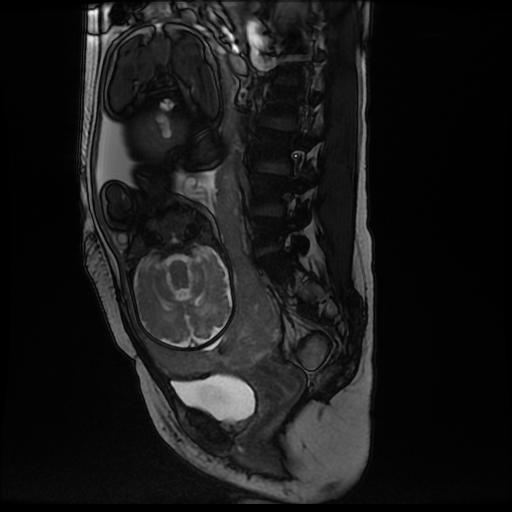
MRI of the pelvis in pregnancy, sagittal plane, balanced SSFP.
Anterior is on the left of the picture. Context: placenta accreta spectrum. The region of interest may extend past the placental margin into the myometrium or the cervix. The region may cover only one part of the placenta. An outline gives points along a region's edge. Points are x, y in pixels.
Measurements: From top to bottom the placental region of interest covers roughly 50% of the picture.
Position of the placental region of interest: outline 233,158 243,193 243,226 251,259 278,302 283,334 277,348 304,376 290,403 279,407 260,398 252,383 231,373 176,378 163,372 137,331 145,341 171,351 208,351 227,340 239,304 238,266 217,220 214,186 218,168.